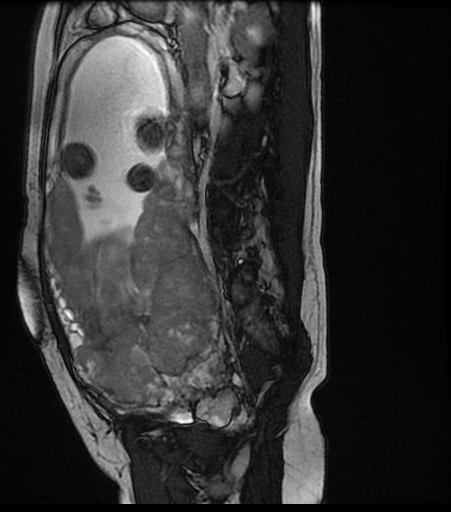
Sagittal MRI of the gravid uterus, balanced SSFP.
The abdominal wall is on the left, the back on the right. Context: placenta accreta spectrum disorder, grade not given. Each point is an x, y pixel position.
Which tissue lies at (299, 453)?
Subcutaneous fat.
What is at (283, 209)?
Paraspinal muscle.
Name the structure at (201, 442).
Pubic bone.
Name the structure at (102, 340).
Placenta.
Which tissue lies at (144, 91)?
Amniotic fluid.